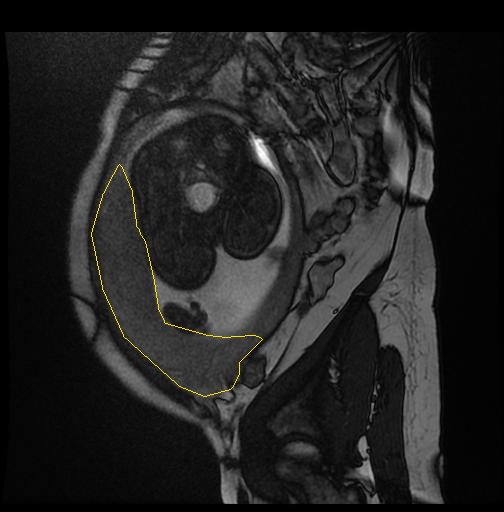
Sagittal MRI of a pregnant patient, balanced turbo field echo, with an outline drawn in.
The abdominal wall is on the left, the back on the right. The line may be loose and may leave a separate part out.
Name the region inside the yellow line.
The placenta accreta region of interest. It takes up about 4% of the picture's area. It is at most about 25% as thick as it is long.